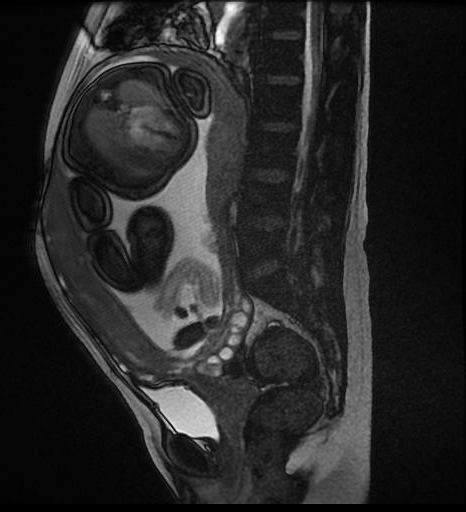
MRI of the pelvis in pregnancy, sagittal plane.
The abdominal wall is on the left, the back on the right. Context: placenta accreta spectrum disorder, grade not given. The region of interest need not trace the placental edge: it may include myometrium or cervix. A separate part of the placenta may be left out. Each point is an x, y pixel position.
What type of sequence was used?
BTFE (balanced gradient echo).
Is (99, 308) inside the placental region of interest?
Yes, it is inside.
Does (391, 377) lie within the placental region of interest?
No, it is outside.
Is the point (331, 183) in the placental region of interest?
No, it lies outside the region.